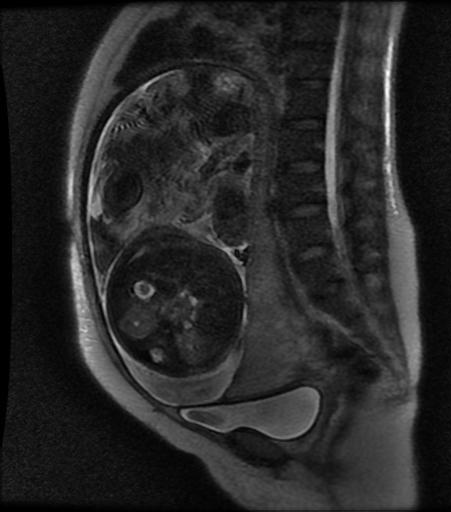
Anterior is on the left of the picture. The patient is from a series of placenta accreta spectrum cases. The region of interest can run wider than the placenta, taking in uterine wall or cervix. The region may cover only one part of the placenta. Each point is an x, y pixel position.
Placental MRI, sagittal, single-shot turbo spin echo.
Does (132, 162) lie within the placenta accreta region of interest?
No.
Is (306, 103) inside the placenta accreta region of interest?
No, it lies outside the region.
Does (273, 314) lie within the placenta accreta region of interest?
Yes, it lies within the region.